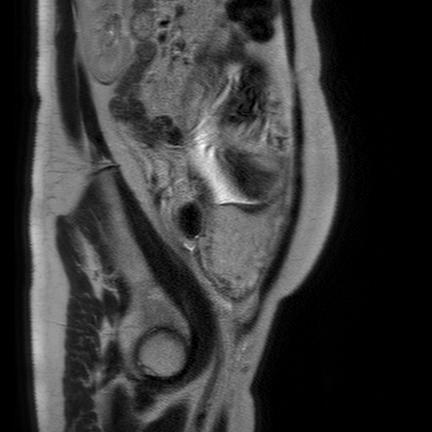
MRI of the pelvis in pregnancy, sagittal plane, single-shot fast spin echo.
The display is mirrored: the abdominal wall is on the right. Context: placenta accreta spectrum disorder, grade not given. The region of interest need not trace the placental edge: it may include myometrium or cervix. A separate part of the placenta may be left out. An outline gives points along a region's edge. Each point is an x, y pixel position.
Placental region of interest: outline 279,197 252,212 208,205 199,254 223,294 243,296 265,266 283,233 287,206.
At its thickest the region measures about 65% of its long extent.